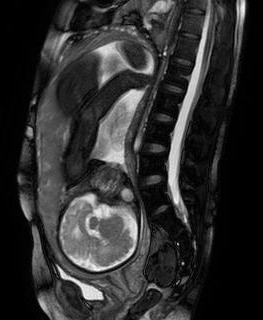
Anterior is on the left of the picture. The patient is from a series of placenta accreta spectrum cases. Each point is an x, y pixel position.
Sagittal MRI of the gravid uterus, balanced turbo field echo.
Fetal limb: (135, 80), (82, 85) and (92, 115).
Maternal vertebral body: (166, 102).
Placenta: (45, 154) and (48, 208).
Rectum or sigmoid colon: (161, 274).